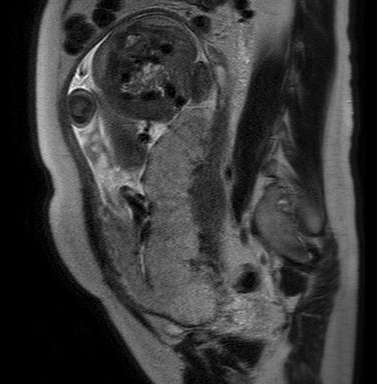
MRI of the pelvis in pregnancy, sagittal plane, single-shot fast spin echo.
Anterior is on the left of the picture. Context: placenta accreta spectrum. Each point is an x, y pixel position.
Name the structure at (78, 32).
Maternal bowel.
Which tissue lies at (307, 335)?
Gluteal muscle.
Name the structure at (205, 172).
Myometrium.
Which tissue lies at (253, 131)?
Iliopsoas muscle.
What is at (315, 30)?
Paraspinal muscle.